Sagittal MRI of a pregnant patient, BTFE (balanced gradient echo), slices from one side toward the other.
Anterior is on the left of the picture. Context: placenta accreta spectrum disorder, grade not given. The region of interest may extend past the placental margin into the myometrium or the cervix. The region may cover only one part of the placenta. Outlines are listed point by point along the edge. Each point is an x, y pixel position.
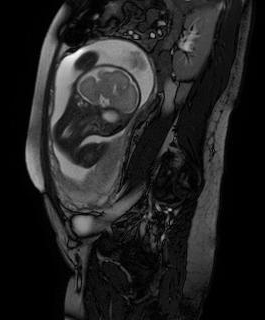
Image 1: region of interest for placenta accreta, outline (130, 128) (122, 175) (111, 204) (90, 213) (65, 207) (56, 191) (51, 168) (52, 158) (63, 174) (74, 181) (82, 182).
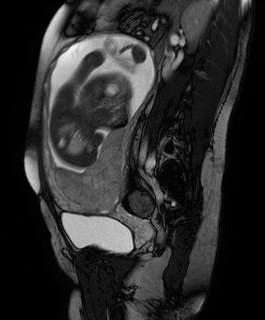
Image 2: region of interest, outline (132, 124) (122, 203) (128, 213) (148, 220) (144, 226) (127, 227) (112, 216) (82, 214) (62, 207) (45, 171) (45, 149) (56, 167) (83, 173) (98, 159) (108, 135).
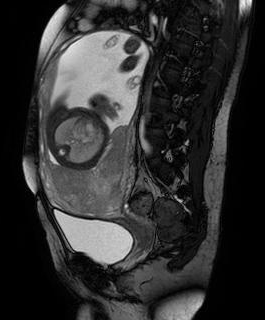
Image 3: region of interest, outline (125, 125) (135, 128) (133, 162) (137, 177) (125, 206) (131, 215) (145, 220) (147, 217) (153, 236) (148, 244) (140, 242) (122, 224) (76, 217) (53, 205) (45, 193) (39, 167) (44, 157) (67, 171) (97, 169) (108, 154) (113, 132).
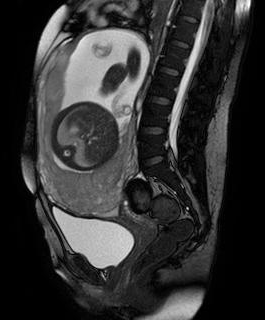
Image 4: region of interest, outline (71, 40) (74, 48) (65, 61) (63, 92) (50, 123) (49, 152) (57, 166) (85, 174) (114, 157) (132, 122) (137, 166) (135, 175) (123, 187) (125, 199) (137, 213) (153, 220) (153, 234) (135, 238) (114, 220) (75, 216) (50, 199) (40, 180) (38, 86) (54, 53).
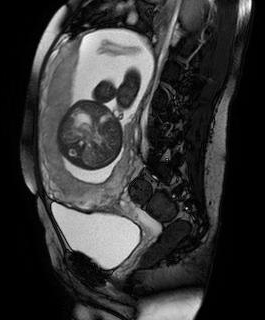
Image 5: region of interest, outline (69, 43) (76, 44) (76, 50) (70, 99) (56, 126) (60, 162) (76, 180) (99, 185) (109, 178) (123, 155) (127, 126) (137, 121) (143, 164) (127, 185) (132, 203) (129, 214) (80, 211) (49, 197) (42, 182) (37, 140) (39, 89) (47, 58) (57, 45).
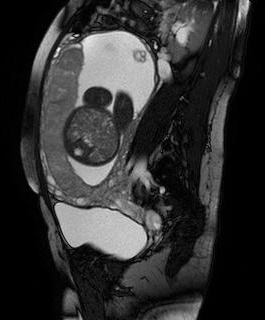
Image 6: region of interest, outline (70, 47) (81, 50) (76, 76) (78, 96) (63, 122) (61, 145) (66, 160) (84, 183) (93, 186) (103, 182) (127, 128) (137, 121) (127, 156) (128, 194) (116, 205) (77, 206) (57, 198) (47, 186) (39, 152) (40, 108) (48, 70) (54, 58).
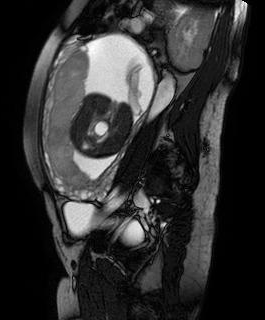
Image 7: region of interest, outline (67, 47) (86, 57) (86, 70) (81, 78) (83, 90) (69, 122) (71, 153) (75, 164) (84, 174) (96, 178) (109, 173) (110, 179) (92, 200) (71, 200) (59, 192) (52, 184) (41, 158) (40, 132) (47, 83) (56, 60).
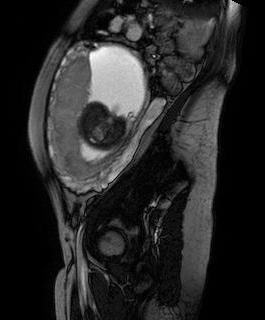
Image 8: region of interest, outline (71, 53) (84, 55) (90, 66) (88, 87) (74, 121) (78, 158) (92, 162) (120, 152) (114, 173) (100, 190) (75, 190) (63, 180) (49, 155) (45, 128) (49, 90) (59, 63).